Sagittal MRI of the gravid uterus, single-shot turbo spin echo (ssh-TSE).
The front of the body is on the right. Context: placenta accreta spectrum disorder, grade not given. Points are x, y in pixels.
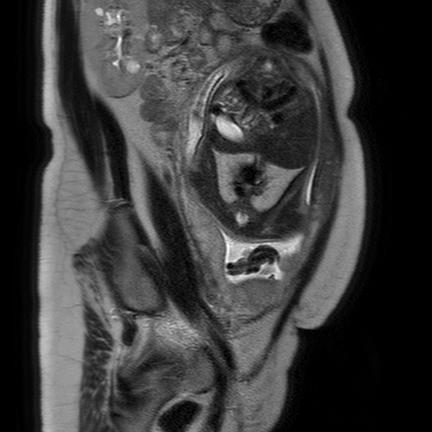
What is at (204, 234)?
Myometrium.
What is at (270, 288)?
Placenta.
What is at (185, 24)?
Maternal bowel.
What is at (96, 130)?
Paraspinal muscle.
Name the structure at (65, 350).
Subcutaneous fat.